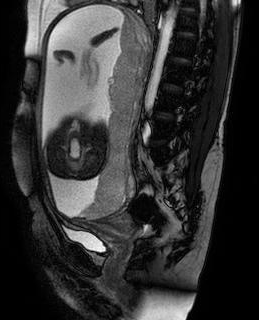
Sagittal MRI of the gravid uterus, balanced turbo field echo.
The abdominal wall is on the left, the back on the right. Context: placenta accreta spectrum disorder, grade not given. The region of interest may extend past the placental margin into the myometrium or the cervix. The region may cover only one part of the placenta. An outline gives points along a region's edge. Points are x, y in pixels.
Placenta accreta region of interest: outline (130, 9) (147, 28) (152, 48) (140, 116) (129, 149) (136, 189) (127, 205) (127, 213) (134, 224) (140, 227) (140, 232) (131, 241) (117, 242) (69, 221) (75, 220) (95, 199) (100, 176) (109, 158) (113, 112) (111, 84) (113, 72) (124, 51) (121, 42).
The region fills about 9% of the picture.